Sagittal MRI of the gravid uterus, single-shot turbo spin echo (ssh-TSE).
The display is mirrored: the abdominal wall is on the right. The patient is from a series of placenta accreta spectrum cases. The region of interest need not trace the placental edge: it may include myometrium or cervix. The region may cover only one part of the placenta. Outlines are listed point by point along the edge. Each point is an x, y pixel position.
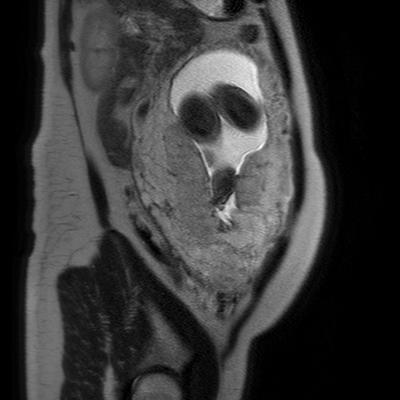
Measurements: The placenta accreta region of interest spans about 45% of the picture's height.
Position of the placenta accreta region of interest: outline 170,123 133,127 132,172 154,220 193,278 234,294 254,277 290,208 293,172 285,147 279,139 246,157 227,231 209,209 206,172 197,150.